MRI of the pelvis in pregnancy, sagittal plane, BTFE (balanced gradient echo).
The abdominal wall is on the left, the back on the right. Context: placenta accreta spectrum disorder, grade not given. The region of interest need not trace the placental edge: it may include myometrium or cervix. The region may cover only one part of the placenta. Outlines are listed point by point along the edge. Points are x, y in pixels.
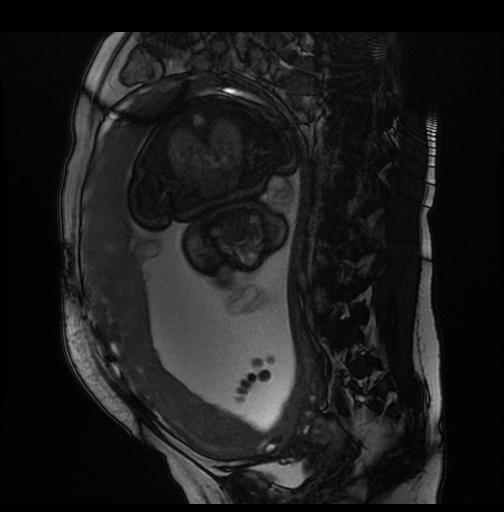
Placenta accreta region of interest: outline (111, 124) (143, 132) (121, 191) (151, 349) (200, 401) (263, 431) (261, 442) (239, 457) (222, 461) (201, 454) (173, 434) (115, 374) (93, 326) (80, 228) (96, 134).
- At its thickest the region measures about 15% of its long extent.